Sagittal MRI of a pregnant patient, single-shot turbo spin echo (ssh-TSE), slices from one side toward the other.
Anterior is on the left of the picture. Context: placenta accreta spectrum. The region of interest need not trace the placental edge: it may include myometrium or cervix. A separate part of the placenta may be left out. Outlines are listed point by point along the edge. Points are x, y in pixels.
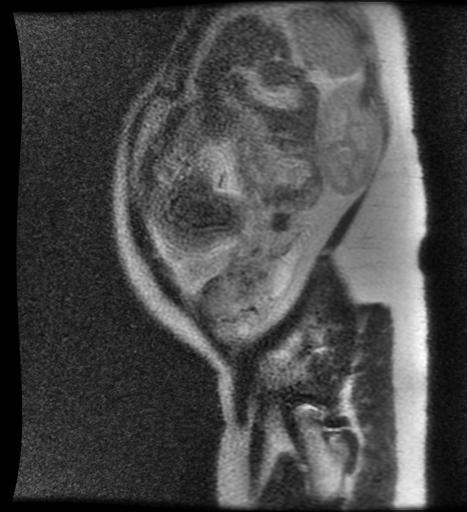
Image 1: placenta accreta region of interest, outline (248, 143) (258, 152) (275, 199) (271, 221) (275, 273) (258, 315) (232, 340) (212, 330) (199, 308) (199, 292) (235, 260) (239, 241) (254, 216) (253, 199) (244, 184).
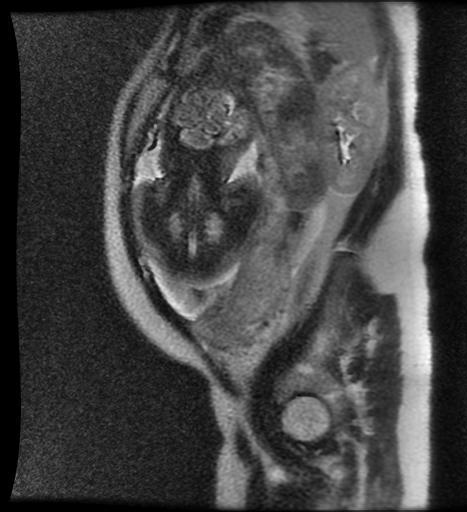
Image 2: region of interest, outline (265, 137) (285, 195) (289, 250) (283, 322) (254, 354) (203, 340) (194, 326) (232, 296) (242, 257) (264, 221) (270, 201) (264, 185).
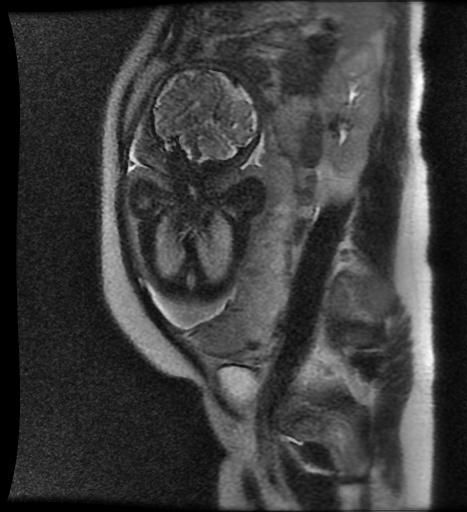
Image 3: region of interest, outline (273, 123) (281, 148) (294, 164) (297, 183) (291, 237) (292, 297) (279, 343) (264, 360) (214, 360) (197, 351) (183, 332) (212, 326) (233, 299) (239, 288) (236, 284) (247, 276) (251, 227) (269, 212) (273, 199) (268, 166).
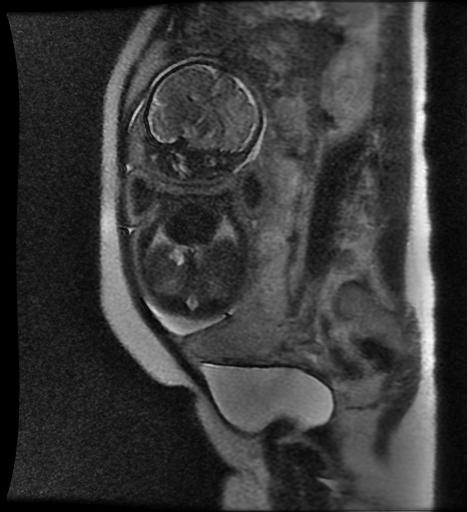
Image 4: region of interest, outline (275, 103) (275, 116) (300, 168) (289, 293) (310, 343) (298, 361) (272, 364) (212, 362) (194, 356) (180, 342) (188, 335) (220, 325) (239, 306) (259, 248) (258, 223) (274, 204) (279, 189) (271, 158).
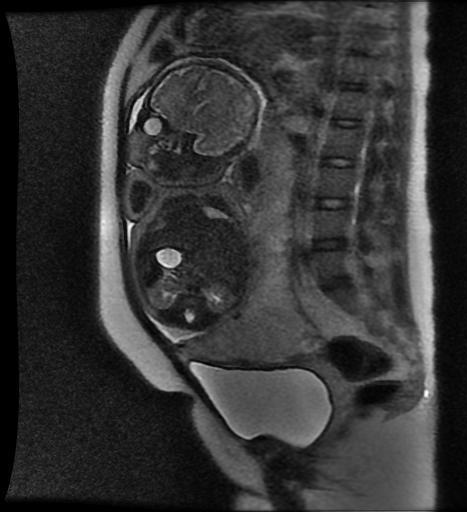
Image 5: region of interest, outline (271, 101) (287, 120) (294, 148) (292, 286) (321, 344) (312, 356) (292, 363) (228, 369) (187, 357) (178, 347) (233, 321) (253, 293) (256, 275) (251, 215) (266, 175) (263, 133).
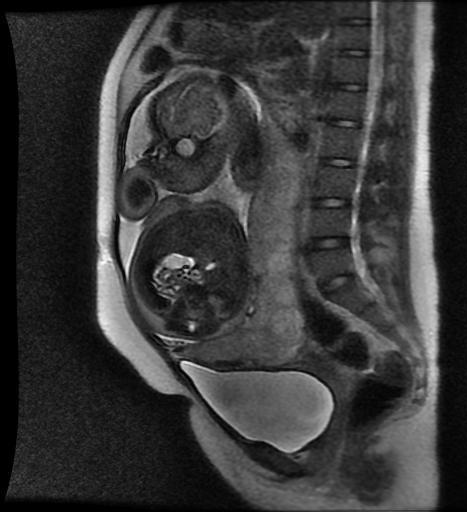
Image 6: region of interest, outline (266, 107) (296, 152) (300, 169) (293, 244) (303, 328) (327, 354) (356, 373) (353, 391) (341, 393) (296, 369) (222, 368) (179, 353) (176, 347) (240, 332) (249, 317) (258, 281) (249, 248) (249, 214) (265, 171).
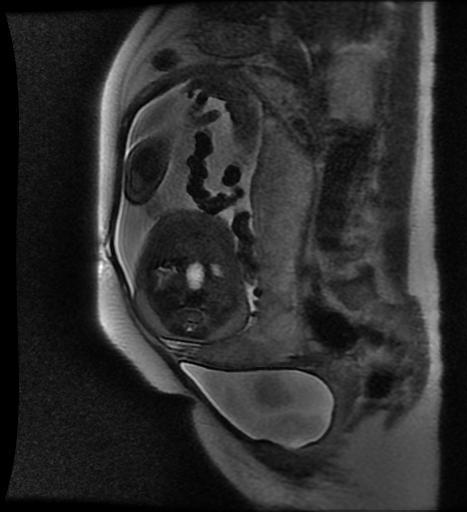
Image 7: region of interest, outline (266, 102) (312, 165) (313, 200) (298, 247) (299, 321) (308, 347) (343, 362) (341, 388) (289, 366) (226, 370) (200, 363) (197, 354) (200, 344) (233, 339) (254, 320) (259, 271) (251, 171) (260, 154).
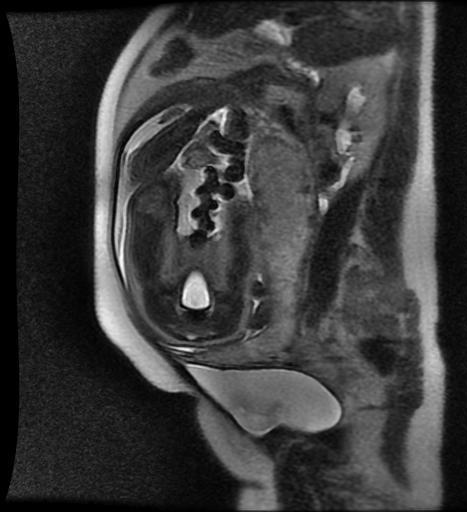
Image 8: region of interest, outline (263, 111) (303, 143) (314, 172) (319, 218) (303, 314) (336, 361) (335, 382) (324, 384) (297, 370) (231, 370) (192, 353) (262, 332) (276, 309) (249, 168).
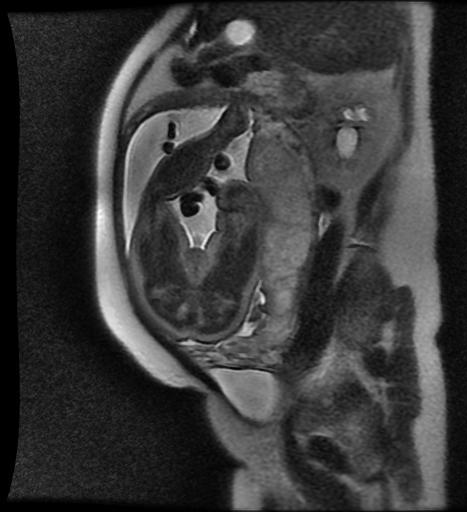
Image 9: region of interest, outline (271, 111) (294, 129) (309, 152) (317, 246) (295, 336) (280, 365) (216, 364) (204, 352) (229, 346) (233, 337) (253, 335) (266, 312) (268, 207) (248, 168) (248, 143) (256, 125).
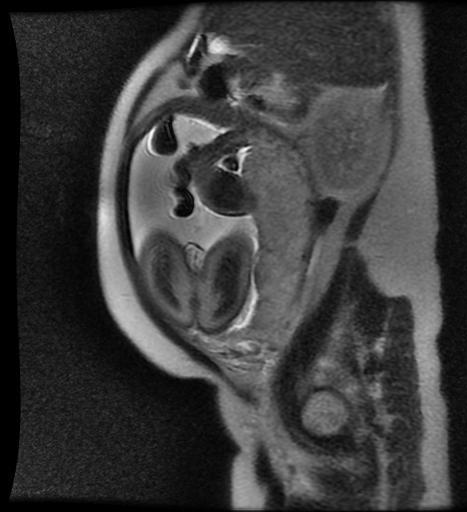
Image 10: region of interest, outline (264, 129) (288, 140) (306, 158) (314, 184) (314, 228) (277, 354) (265, 363) (237, 365) (200, 336) (236, 335) (255, 318) (256, 267) (262, 238) (256, 221) (257, 191) (246, 178) (244, 158).
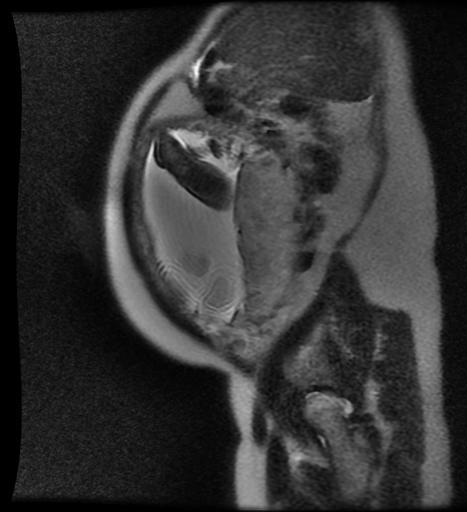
Image 11: region of interest, outline (260, 139) (282, 155) (298, 177) (305, 226) (293, 299) (276, 329) (253, 354) (224, 350) (221, 340) (248, 309) (249, 277) (240, 255) (236, 197) (245, 156).